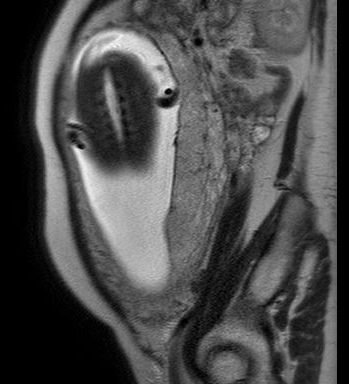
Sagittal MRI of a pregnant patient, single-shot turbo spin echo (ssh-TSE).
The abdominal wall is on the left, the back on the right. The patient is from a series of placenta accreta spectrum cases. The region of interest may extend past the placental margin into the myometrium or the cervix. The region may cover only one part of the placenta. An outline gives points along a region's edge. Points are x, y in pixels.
{"region of interest for placenta accreta": "outline 165,36 175,37 189,47 208,74 217,103 227,168 223,203 208,257 188,305 176,308 173,294 175,274 166,226 173,205 176,141 183,95 169,59 154,40"}
At its thickest the region measures about 20% of its long extent.